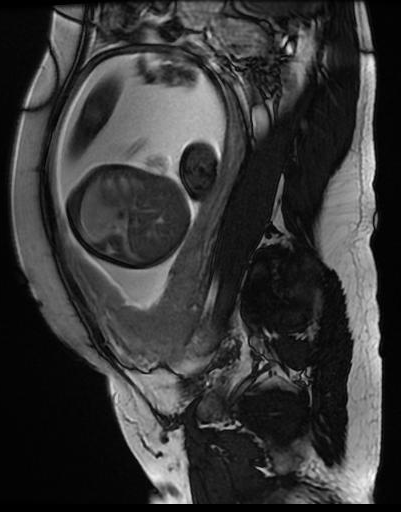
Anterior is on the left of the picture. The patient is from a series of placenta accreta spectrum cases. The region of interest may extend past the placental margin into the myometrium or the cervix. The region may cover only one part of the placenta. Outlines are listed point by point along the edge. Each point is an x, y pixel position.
Sagittal MRI of a pregnant patient, BTFE (balanced gradient echo).
Placental region of interest: outline 225,85 237,105 243,151 213,235 204,300 179,365 163,364 142,372 129,367 107,343 69,265 69,242 109,281 127,306 154,303 221,170 231,106.
Measurements: From top to bottom the region covers roughly 55% of the picture.